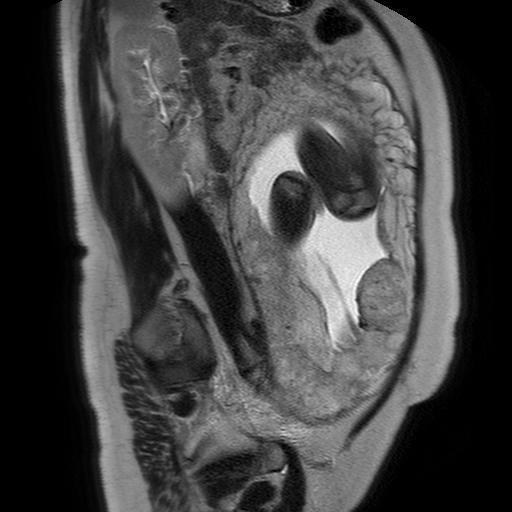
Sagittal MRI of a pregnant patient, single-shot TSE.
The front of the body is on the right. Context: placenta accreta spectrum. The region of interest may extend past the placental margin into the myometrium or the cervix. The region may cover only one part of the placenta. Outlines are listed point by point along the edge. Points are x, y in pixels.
Measurements: From top to bottom the region of interest for placenta accreta covers roughly 45% of the picture.
Position of the region of interest for placenta accreta: outline 235,183 234,242 270,334 270,399 317,421 363,402 396,364 410,315 415,265 406,246 395,242 392,254 362,277 362,336 336,347 324,311.